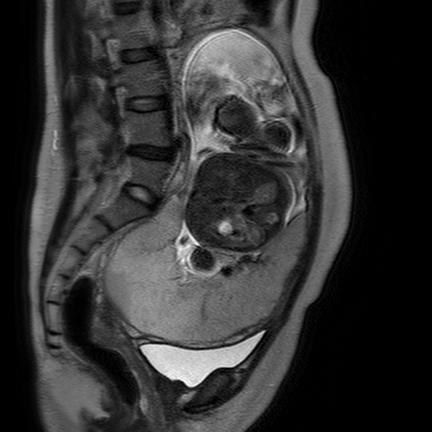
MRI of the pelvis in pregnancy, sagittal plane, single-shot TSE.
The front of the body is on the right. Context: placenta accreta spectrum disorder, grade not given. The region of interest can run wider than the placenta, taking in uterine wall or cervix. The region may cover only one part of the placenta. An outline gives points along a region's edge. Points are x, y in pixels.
The placental region of interest spans about 40% of the picture's height. It takes up about 10% of the picture's area.
Placental region of interest: outline 184,177 167,189 162,209 131,226 104,252 98,269 96,341 121,346 166,341 193,349 237,341 266,322 291,291 307,249 306,212 261,257 245,261 230,275 204,279 180,273 173,244.